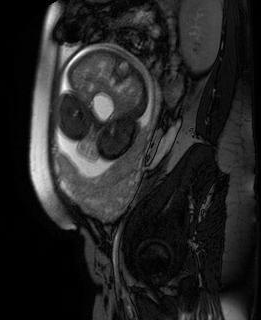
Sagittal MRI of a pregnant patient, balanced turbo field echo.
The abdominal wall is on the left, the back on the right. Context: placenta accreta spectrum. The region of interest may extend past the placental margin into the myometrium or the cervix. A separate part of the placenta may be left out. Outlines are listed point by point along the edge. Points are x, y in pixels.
- The placenta accreta region of interest fills about 5% of the picture.
Placenta accreta region of interest: outline (146, 126) (153, 128) (143, 176) (132, 200) (115, 220) (107, 223) (99, 221) (64, 194) (50, 160) (54, 152) (61, 154) (79, 174) (96, 178) (130, 150) (138, 134).